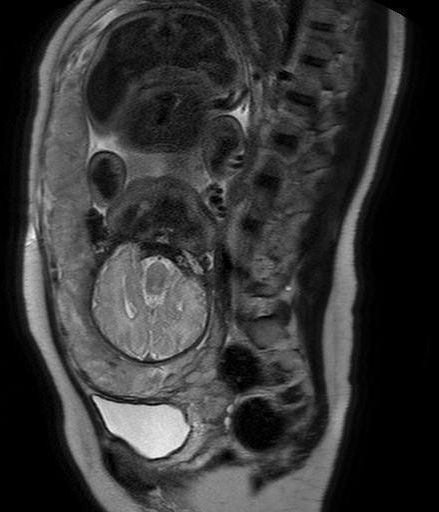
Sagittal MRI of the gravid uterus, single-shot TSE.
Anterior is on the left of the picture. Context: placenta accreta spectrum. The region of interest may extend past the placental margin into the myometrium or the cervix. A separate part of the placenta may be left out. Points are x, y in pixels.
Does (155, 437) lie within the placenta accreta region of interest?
No, it lies outside the region.
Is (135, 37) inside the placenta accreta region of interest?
No, it lies outside the region.
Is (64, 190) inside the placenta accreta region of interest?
Yes, it is inside.